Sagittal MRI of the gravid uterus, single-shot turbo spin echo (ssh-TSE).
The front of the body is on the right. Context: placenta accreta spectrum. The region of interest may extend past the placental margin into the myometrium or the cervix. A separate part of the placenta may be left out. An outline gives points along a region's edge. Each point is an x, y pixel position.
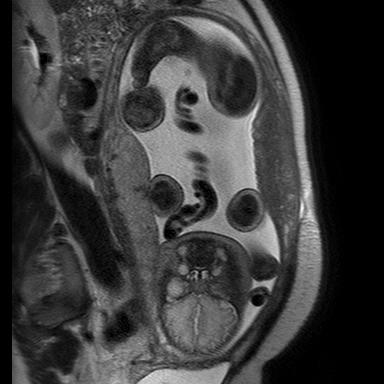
- The region of interest for placenta accreta fills about 5% of the picture.
- From top to bottom the region covers roughly 65% of the picture.
Position of the region of interest for placenta accreta: outline 118,122 103,122 100,160 103,191 144,318 143,327 131,338 134,354 160,366 175,363 156,339 152,271 157,233 144,188 144,149.